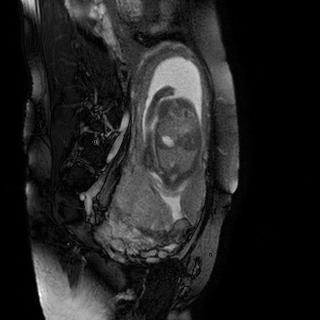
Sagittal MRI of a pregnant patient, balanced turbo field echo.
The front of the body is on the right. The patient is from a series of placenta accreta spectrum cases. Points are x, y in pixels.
Position of the paraspinal muscle: (62, 27).
Position of the maternal bowel: (190, 28).
Position of the amniotic fluid: (181, 74).
Position of the fetal trunk: (180, 124).
Position of the placenta: (161, 237).
Position of the subcutaneous fat: (58, 297).